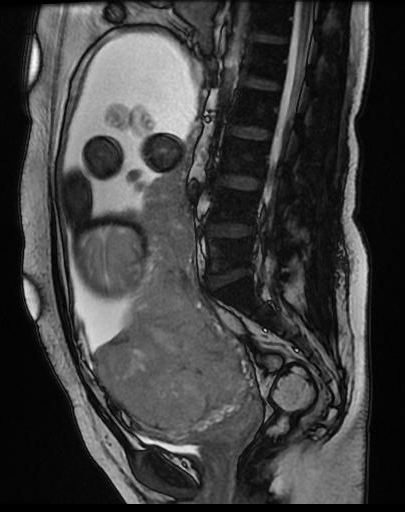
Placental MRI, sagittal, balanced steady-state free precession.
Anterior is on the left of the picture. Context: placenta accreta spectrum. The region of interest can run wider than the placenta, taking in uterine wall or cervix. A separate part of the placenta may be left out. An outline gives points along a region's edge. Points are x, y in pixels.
At its thickest the region of interest for placenta accreta measures about 50% of its long extent. It takes up about 11% of the picture's area.
Position of the region of interest for placenta accreta: outline 188,163 186,200 199,291 249,360 261,399 259,420 238,440 172,443 133,430 116,413 93,362 97,348 129,326 146,291 152,265 148,193 158,179.